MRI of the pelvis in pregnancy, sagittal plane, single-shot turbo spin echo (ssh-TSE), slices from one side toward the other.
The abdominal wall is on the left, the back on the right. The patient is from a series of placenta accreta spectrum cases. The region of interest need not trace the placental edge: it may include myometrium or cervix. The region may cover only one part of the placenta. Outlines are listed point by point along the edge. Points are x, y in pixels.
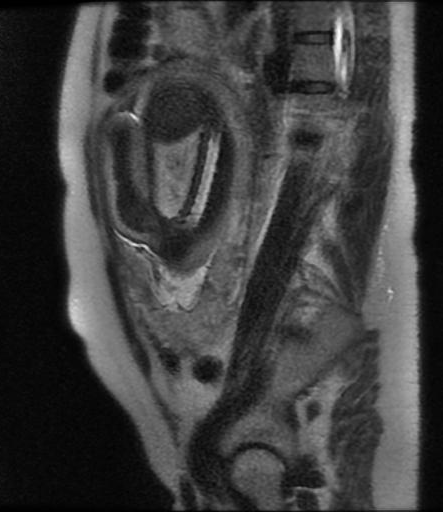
Image 1: region of interest for placenta accreta, outline 194,67 209,70 240,100 253,155 231,323 215,345 198,353 183,353 166,345 142,319 127,290 117,238 139,261 158,309 172,318 195,311 231,209 235,156 227,116 214,94 198,80.
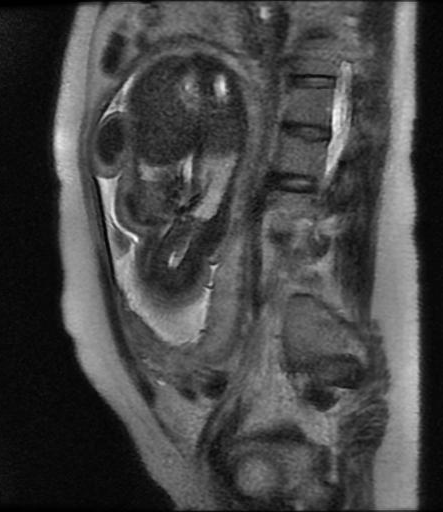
Image 2: region of interest, outline 242,78 257,95 262,128 251,175 242,298 235,340 221,363 197,375 161,378 143,363 124,325 120,299 126,311 158,340 184,348 200,339 208,324 217,272 229,256 235,228 237,193 249,122.
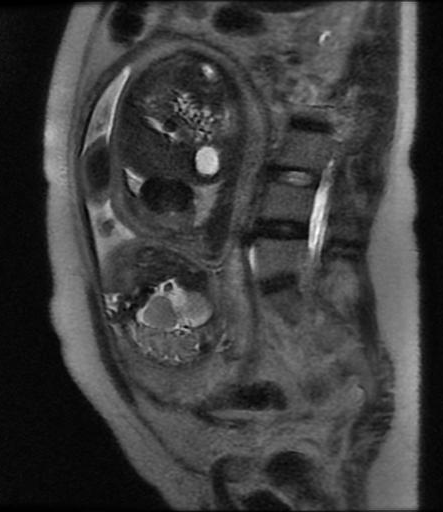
Image 3: region of interest, outline 246,71 265,121 264,160 245,243 255,350 245,378 227,397 201,407 166,404 130,375 115,344 113,324 143,361 159,367 190,368 229,352 230,325 222,287 250,163 251,124 241,91.
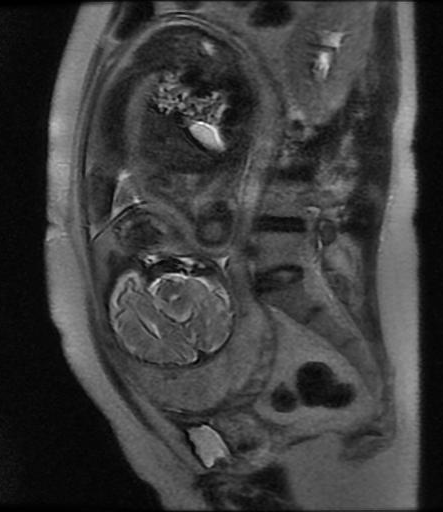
Image 4: region of interest, outline 242,43 253,48 274,84 282,107 281,138 254,206 245,262 254,294 270,327 273,346 271,372 247,408 192,416 164,408 142,392 117,358 120,348 132,361 152,368 191,368 212,361 227,348 240,328 236,290 228,265 255,153 260,116 250,60.
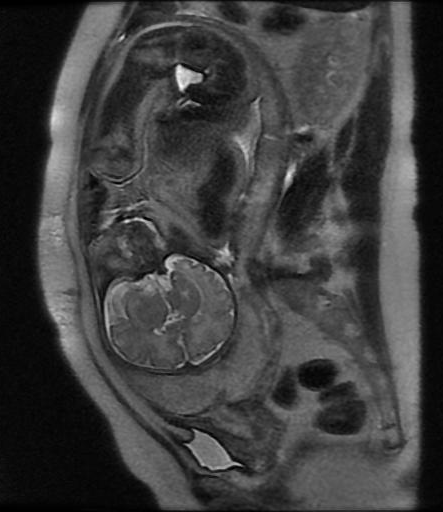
Image 5: region of interest, outline 265,69 273,76 283,106 288,153 277,196 250,258 256,291 281,330 277,360 262,402 280,430 275,447 257,470 231,457 204,432 155,409 118,371 196,376 231,350 241,325 236,246 255,184.
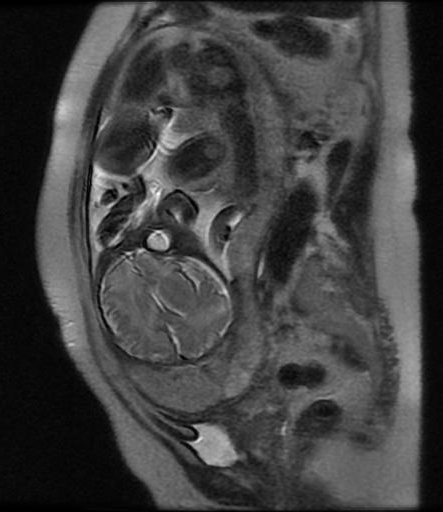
Image 6: region of interest, outline 235,41 258,60 273,82 286,127 283,183 272,224 255,257 256,307 266,331 267,349 256,377 242,396 224,410 194,418 156,405 130,383 117,358 150,368 204,368 237,327 238,296 230,268 232,242 259,196 261,162 251,119 251,89.
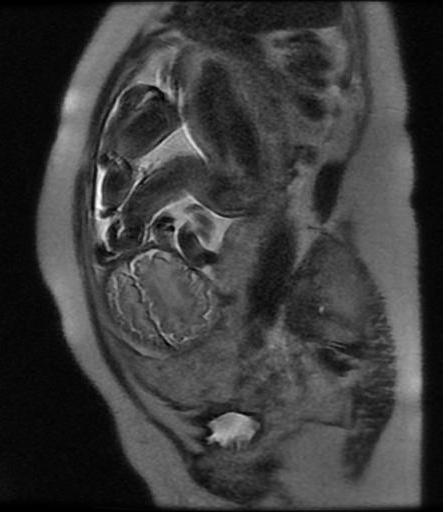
Image 7: region of interest, outline 233,60 265,81 280,114 286,199 279,217 258,240 248,291 244,379 225,407 193,408 154,393 125,366 104,328 150,359 174,358 211,336 218,317 221,247 238,220 254,217 265,207 266,197 264,134.
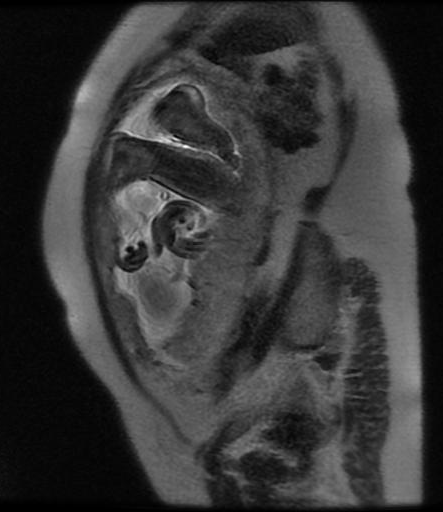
Image 8: region of interest, outline 219,83 228,84 250,111 267,180 266,223 237,323 219,356 202,369 171,357 161,344 182,329 197,289 190,269 207,256 220,221 242,214 245,157 235,131 208,105.
The region is largest on image 5.